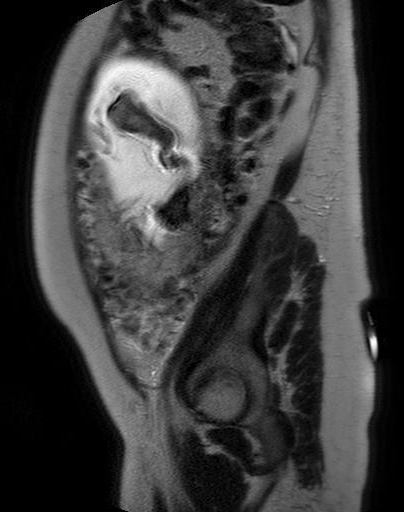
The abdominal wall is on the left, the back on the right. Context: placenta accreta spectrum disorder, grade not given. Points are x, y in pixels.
Sagittal MRI of a pregnant patient, single-shot turbo spin echo.
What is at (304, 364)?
Gluteal muscle.
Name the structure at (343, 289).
Subcutaneous fat.
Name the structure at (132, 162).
Amniotic fluid.
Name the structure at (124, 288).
Placenta.
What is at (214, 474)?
Hip or thigh muscle.